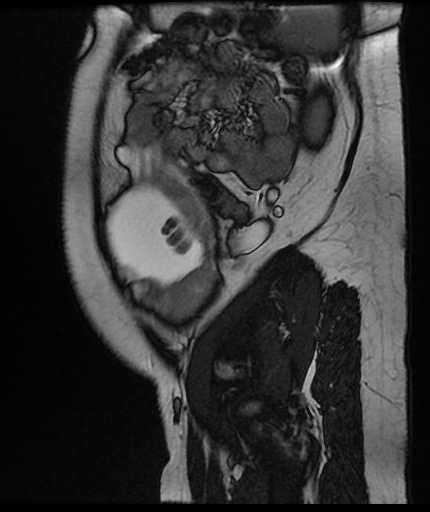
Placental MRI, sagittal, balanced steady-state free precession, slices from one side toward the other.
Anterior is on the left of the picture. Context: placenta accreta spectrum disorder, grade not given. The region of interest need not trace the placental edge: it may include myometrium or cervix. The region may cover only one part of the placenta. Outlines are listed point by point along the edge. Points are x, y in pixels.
Image 1: placental region of interest, outline 214,261 219,278 207,305 173,320 168,320 154,306 168,288 203,264.
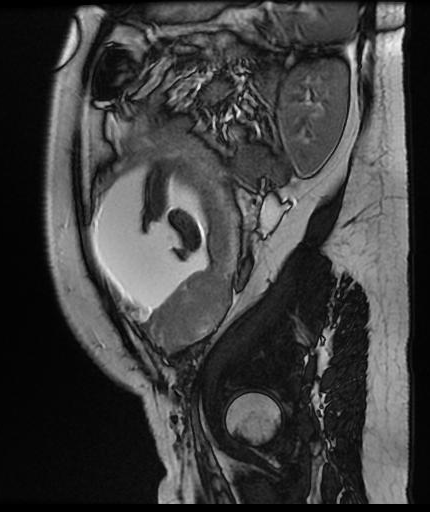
Image 2: region of interest, outline 188,135 221,161 238,207 240,255 231,305 220,321 207,337 168,354 145,339 136,321 147,322 184,278 210,266 200,191 177,172 171,156 174,140.
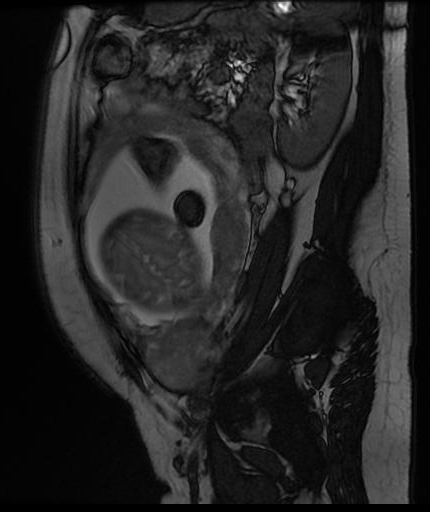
Image 3: region of interest, outline 193,120 221,129 240,151 251,211 219,378 188,394 165,382 138,351 101,289 144,328 194,314 207,297 219,195 214,175 183,138 180,127.
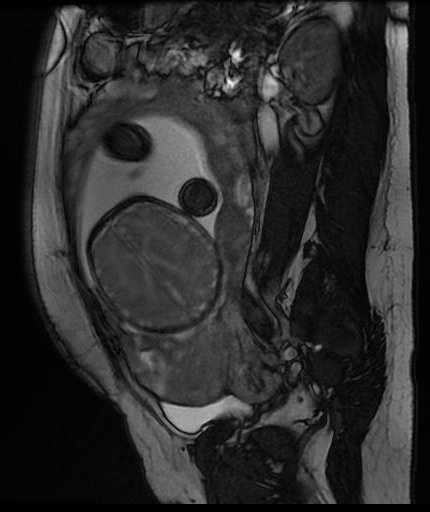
Image 4: region of interest, outline 168,94 200,97 229,114 254,178 252,233 239,300 240,338 234,369 228,389 216,400 198,406 156,397 132,377 105,317 132,332 178,344 193,338 214,312 223,289 223,255 216,235 221,181 206,166 205,150 191,123 164,106.
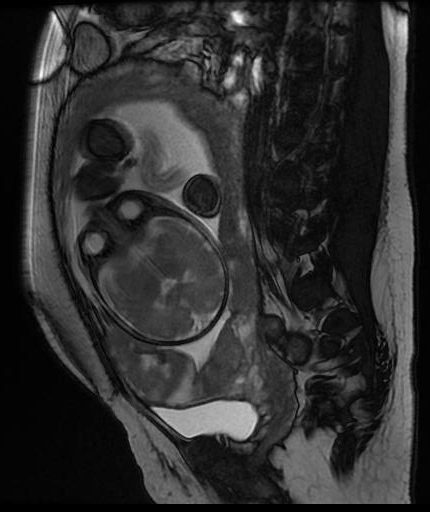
Image 5: region of interest, outline 169,81 211,91 238,110 261,330 272,352 290,372 290,398 272,418 248,400 222,399 180,408 158,405 134,393 98,314 152,348 190,359 195,375 228,328 233,267 220,233 222,184 208,137 169,100.
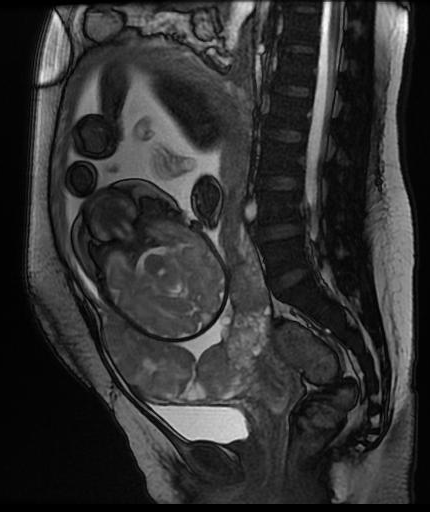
Image 6: region of interest, outline 215,76 235,87 251,115 243,206 246,233 256,247 273,309 270,341 299,376 302,387 289,408 267,423 217,403 168,404 135,396 103,344 103,328 93,303 103,304 148,338 186,349 198,363 204,351 227,335 232,309 231,271 220,242 225,218 219,173 222,145 219,124 205,92.
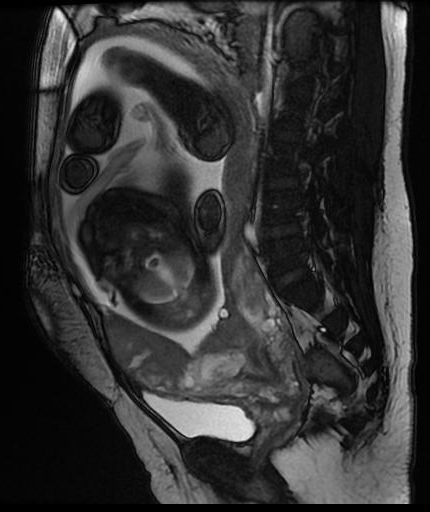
Image 7: region of interest, outline 221,73 244,91 254,114 256,162 243,224 244,241 286,318 306,372 300,407 280,419 219,401 168,398 137,382 114,351 101,319 111,310 185,352 202,343 216,321 225,301 224,168 234,132 218,82.
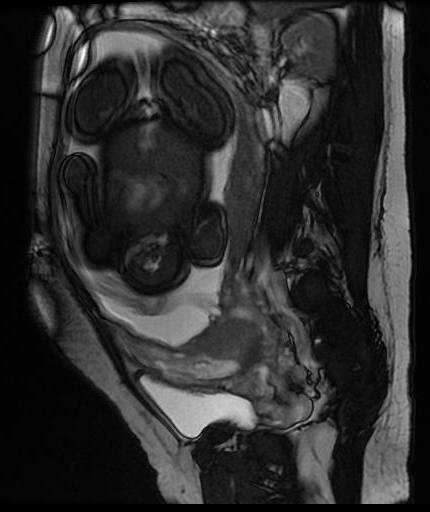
Image 8: region of interest, outline 224,73 249,94 264,135 267,166 246,242 247,270 273,320 274,341 264,381 189,386 133,361 106,319 177,346 220,310 230,250 224,197 237,149 233,89.
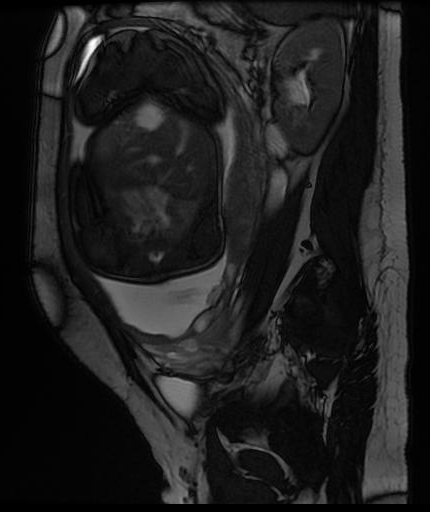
Image 9: region of interest, outline 215,62 231,69 257,102 265,129 264,179 245,258 236,343 216,371 195,375 159,362 125,325 153,336 179,339 207,310 227,269 226,180 233,162 233,117 212,69.
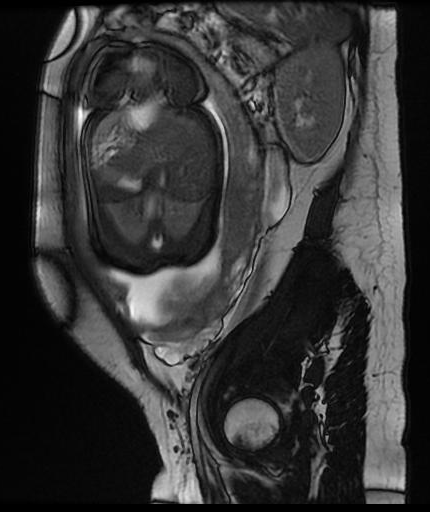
Image 10: region of interest, outline 207,68 227,84 260,135 282,149 288,175 287,209 263,233 247,278 214,339 179,363 163,360 132,326 150,327 173,318 199,303 220,277 229,163 226,134 210,91.
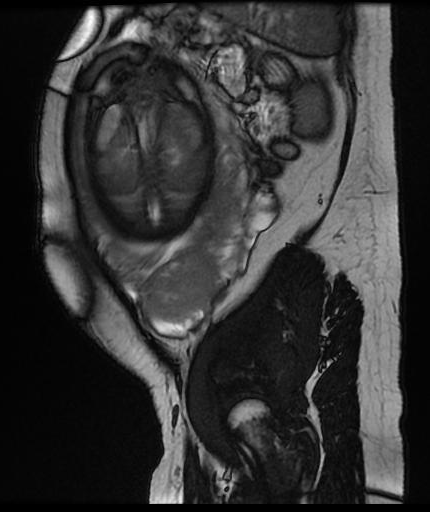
Image 11: region of interest, outline 203,86 220,96 238,129 253,181 275,189 278,211 251,237 241,266 196,329 185,336 160,335 139,293 150,276 178,255 211,189 218,153.